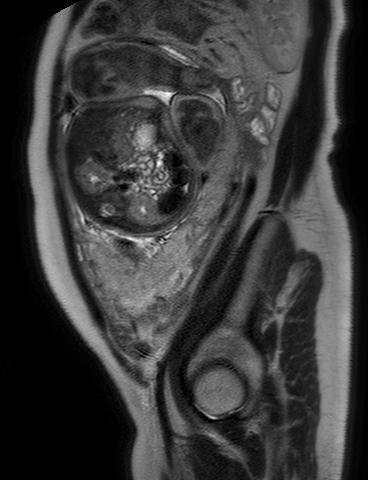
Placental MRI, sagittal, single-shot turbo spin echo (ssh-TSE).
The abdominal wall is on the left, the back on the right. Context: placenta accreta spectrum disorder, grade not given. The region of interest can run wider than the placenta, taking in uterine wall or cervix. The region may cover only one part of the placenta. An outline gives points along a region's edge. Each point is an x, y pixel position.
The region of interest for placenta accreta fills about 7% of the picture.
{"region of interest for placenta accreta": "outline (230, 95) (244, 152) (243, 178) (236, 198) (154, 355) (132, 359) (112, 334) (93, 292) (78, 248) (76, 212) (90, 234) (107, 244) (135, 275) (190, 219) (222, 170)"}